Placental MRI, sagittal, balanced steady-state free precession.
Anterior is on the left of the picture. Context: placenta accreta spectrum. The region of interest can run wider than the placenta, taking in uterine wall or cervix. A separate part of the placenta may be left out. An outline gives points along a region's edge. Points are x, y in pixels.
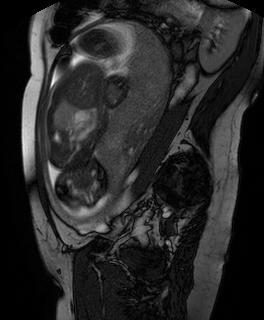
Placental region of interest: outline 140,23 158,32 169,55 172,78 157,126 115,194 98,156 98,146 111,115 130,92 129,70 137,52 134,27.
- The region fills about 7% of the picture.
- From top to bottom the region covers roughly 55% of the picture.